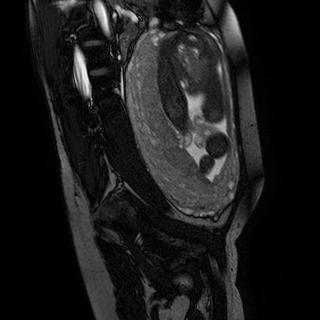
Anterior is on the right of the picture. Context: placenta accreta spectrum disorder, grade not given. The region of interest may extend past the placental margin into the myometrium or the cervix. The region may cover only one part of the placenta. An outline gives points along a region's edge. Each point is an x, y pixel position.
MRI of the pelvis in pregnancy, sagittal plane, balanced steady-state free precession.
Placental region of interest: outline 153,31 137,38 124,79 139,155 167,199 184,214 217,214 230,203 237,185 212,184 205,178 192,156 179,147 163,118 155,82 157,35.
The region spans about 60% of the picture's height. It fills about 7% of the picture.